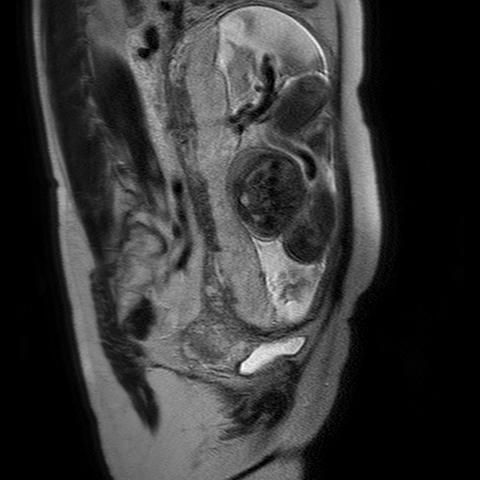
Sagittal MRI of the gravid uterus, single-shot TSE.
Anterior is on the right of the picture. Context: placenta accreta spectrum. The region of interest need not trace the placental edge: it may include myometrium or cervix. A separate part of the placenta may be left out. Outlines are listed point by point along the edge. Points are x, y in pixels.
From top to bottom the region of interest for placenta accreta covers roughly 75% of the picture.
{"region of interest for placenta accreta": "outline 209,16 171,50 168,84 205,248 204,300 185,336 185,355 202,364 227,365 246,359 273,334 273,320 257,254 225,200 221,174 236,136"}